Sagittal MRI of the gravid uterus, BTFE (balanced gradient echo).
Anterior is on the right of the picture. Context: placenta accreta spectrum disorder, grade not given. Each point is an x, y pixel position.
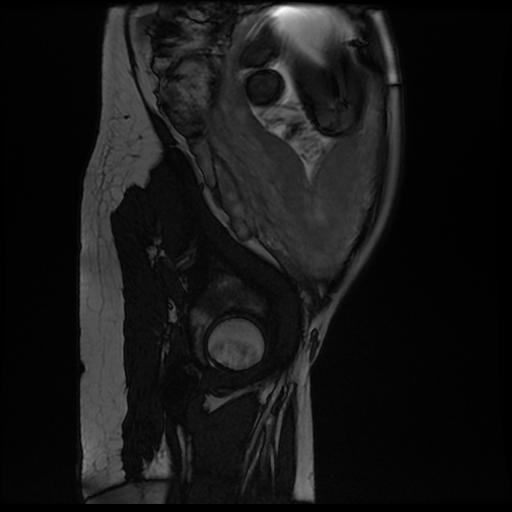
Fetal limb: (329, 116).
Subcutaneous fat: (130, 152) and (105, 272).
Placenta: (288, 168) and (319, 214).
Gluteal muscle: (141, 344).
Hip or thigh muscle: (216, 438) and (282, 474).